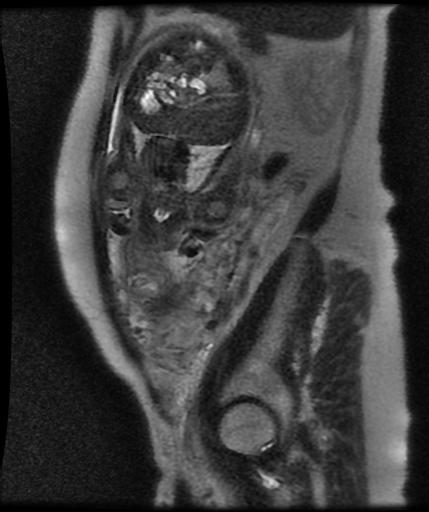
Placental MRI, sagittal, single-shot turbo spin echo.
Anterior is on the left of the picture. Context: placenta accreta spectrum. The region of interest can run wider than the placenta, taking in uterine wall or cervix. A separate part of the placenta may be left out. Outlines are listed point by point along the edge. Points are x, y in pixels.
Position of the placental region of interest: outline (254, 205) (247, 241) (232, 267) (225, 302) (208, 340) (186, 365) (153, 356) (139, 337) (138, 321) (180, 294) (208, 251).
- At its thickest the region measures about 30% of its long extent.
- It spans about 30% of the picture's height.